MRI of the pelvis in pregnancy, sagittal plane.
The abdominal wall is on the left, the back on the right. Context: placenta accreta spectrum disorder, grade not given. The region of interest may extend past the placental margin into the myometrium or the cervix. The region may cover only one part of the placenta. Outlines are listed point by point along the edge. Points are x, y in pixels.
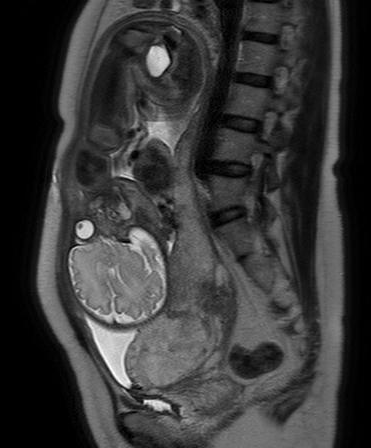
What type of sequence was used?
Single-shot turbo spin echo.
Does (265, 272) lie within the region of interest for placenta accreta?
No.
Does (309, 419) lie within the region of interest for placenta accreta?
No, it lies outside the region.
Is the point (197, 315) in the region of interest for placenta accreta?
Yes, it is inside.
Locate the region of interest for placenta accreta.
Region of interest for placenta accreta: outline 194,124 189,157 191,191 233,291 227,336 214,371 199,382 145,391 131,384 125,369 125,353 170,305 173,286 170,261 180,237 174,203 176,151.